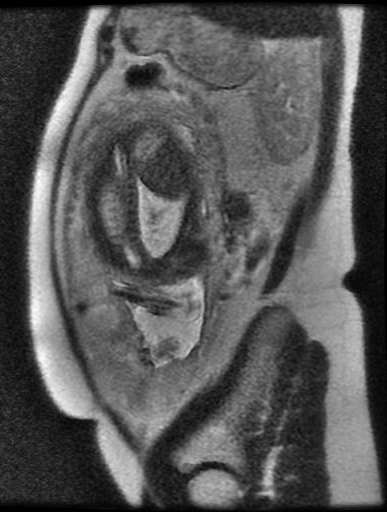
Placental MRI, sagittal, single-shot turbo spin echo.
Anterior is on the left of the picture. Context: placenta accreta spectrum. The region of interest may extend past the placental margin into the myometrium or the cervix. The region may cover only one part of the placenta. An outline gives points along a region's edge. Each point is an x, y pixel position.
- At its thickest the placental region of interest measures about 25% of its long extent.
Position of the placental region of interest: outline 70,221 84,227 150,364 174,361 202,342 173,408 134,421 112,400 88,358 67,298 64,235.